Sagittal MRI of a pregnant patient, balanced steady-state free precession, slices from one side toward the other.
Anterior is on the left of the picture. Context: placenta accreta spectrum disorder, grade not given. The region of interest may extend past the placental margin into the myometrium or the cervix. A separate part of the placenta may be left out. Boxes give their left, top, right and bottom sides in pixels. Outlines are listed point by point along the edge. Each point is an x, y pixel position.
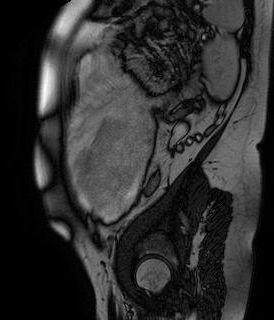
Image 1: region of interest for placenta accreta, box left=68, top=108, right=153, bottom=222.
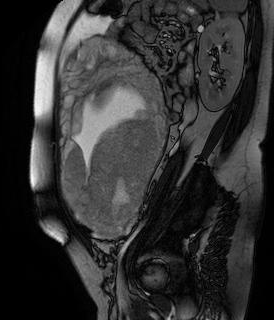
Image 2: region of interest, box left=60, top=108, right=165, bottom=238.
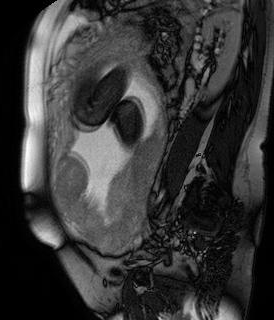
Image 3: region of interest, outline (167, 120) (165, 152) (148, 194) (148, 230) (141, 241) (124, 254) (114, 255) (79, 239) (60, 219) (53, 200) (51, 179) (61, 149) (64, 146) (84, 165) (86, 176) (80, 197) (107, 224) (113, 219) (109, 212) (109, 182).
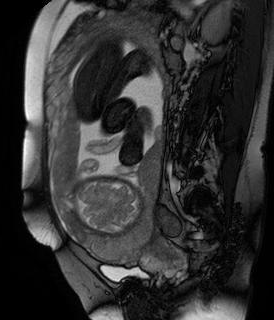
Image 4: region of interest, outline (70, 97) (78, 123) (79, 137) (73, 182) (67, 195) (67, 206) (76, 223) (86, 233) (92, 233) (98, 237) (117, 237) (127, 233) (140, 223) (147, 202) (139, 179) (139, 166) (156, 144) (158, 128) (163, 126) (159, 187) (153, 207) (153, 219) (154, 227) (168, 240) (165, 251) (154, 265) (142, 265) (138, 260) (130, 266) (123, 262) (111, 263) (100, 260) (64, 230) (50, 190) (49, 153) (51, 141).
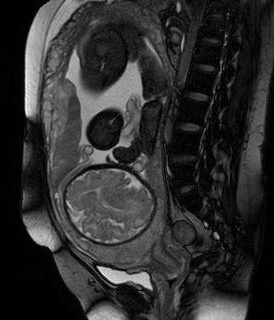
Image 5: region of interest, outline (70, 90) (76, 94) (79, 110) (78, 159) (63, 174) (57, 185) (54, 197) (57, 210) (73, 232) (93, 246) (127, 246) (143, 237) (158, 214) (158, 199) (145, 170) (152, 159) (162, 129) (171, 234) (191, 257) (175, 276) (166, 277) (141, 266) (123, 267) (92, 259) (74, 247) (57, 222) (48, 186) (43, 112) (52, 100).
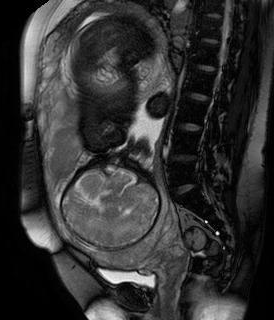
Image 6: region of interest, outline (66, 100) (74, 105) (75, 127) (83, 149) (72, 171) (54, 188) (53, 201) (63, 227) (77, 242) (94, 252) (108, 254) (124, 251) (142, 242) (155, 227) (161, 214) (162, 193) (154, 158) (160, 140) (160, 157) (167, 193) (180, 222) (182, 242) (190, 251) (184, 265) (162, 274) (145, 268) (121, 269) (104, 266) (74, 245) (57, 227) (46, 191) (44, 134) (51, 116).
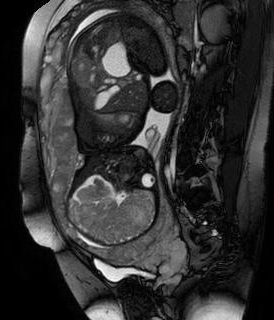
Image 7: region of interest, outline (59, 89) (66, 89) (73, 109) (71, 130) (76, 155) (63, 205) (74, 234) (81, 241) (97, 248) (115, 247) (136, 241) (155, 224) (162, 209) (159, 177) (172, 215) (172, 231) (155, 260) (133, 266) (117, 266) (76, 243) (65, 231) (51, 203) (45, 175) (50, 115).
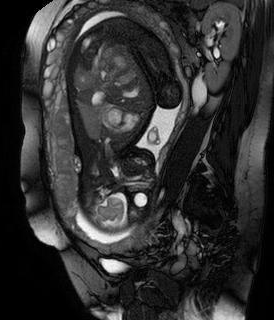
Image 8: region of interest, outline (61, 86) (73, 153) (76, 183) (74, 222) (93, 241) (102, 245) (117, 242) (126, 237) (139, 224) (146, 224) (140, 247) (127, 248) (123, 252) (110, 251) (106, 254) (79, 237) (61, 215) (50, 175) (46, 149) (48, 100).
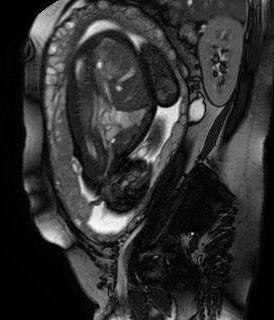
Image 9: region of interest, outline (59, 103) (64, 107) (75, 182) (87, 202) (88, 214) (83, 222) (106, 236) (116, 234) (122, 229) (119, 238) (108, 242) (93, 241) (77, 228) (62, 203) (53, 171) (50, 139) (53, 111).
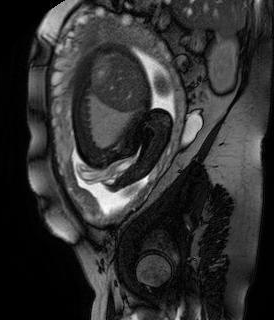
Image 10: region of interest, outline (69, 152) (72, 160) (74, 180) (84, 191) (94, 196) (101, 211) (110, 214) (122, 210) (147, 184) (144, 198) (135, 208) (123, 217) (106, 223) (95, 223) (82, 216) (70, 197) (63, 179) (63, 162).
The region is largest on image 2.